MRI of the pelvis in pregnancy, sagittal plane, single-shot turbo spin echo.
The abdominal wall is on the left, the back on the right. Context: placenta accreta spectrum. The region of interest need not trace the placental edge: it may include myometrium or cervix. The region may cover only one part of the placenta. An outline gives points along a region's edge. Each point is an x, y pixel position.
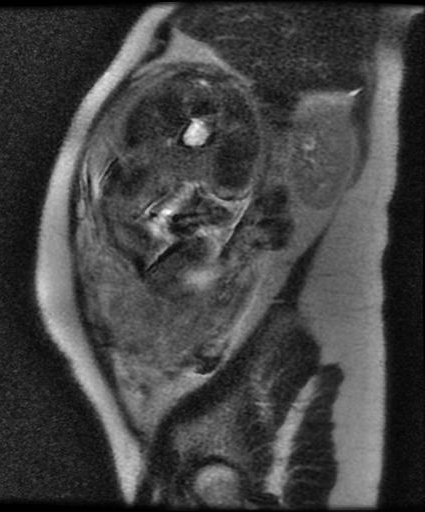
Placenta accreta region of interest: outline 87,233 124,257 153,295 178,299 226,286 232,316 209,345 167,371 105,347 87,321 78,290 75,255.
Measurements: The region spans about 25% of the picture's height. It is at most about 40% as thick as it is long.